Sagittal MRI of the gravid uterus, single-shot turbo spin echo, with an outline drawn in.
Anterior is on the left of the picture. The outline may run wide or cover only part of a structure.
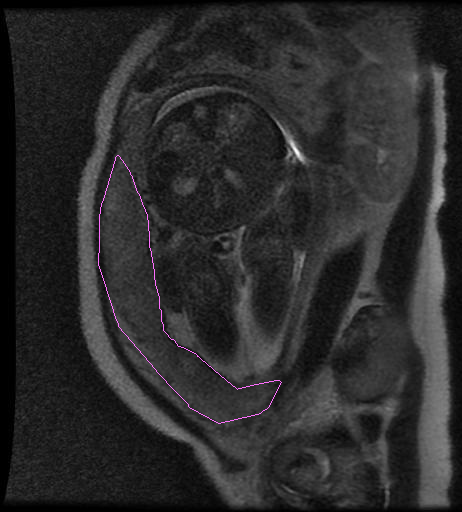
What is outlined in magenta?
The placental region of interest. It spans about 50% of the picture's height. At its thickest the region measures about 15% of its long extent.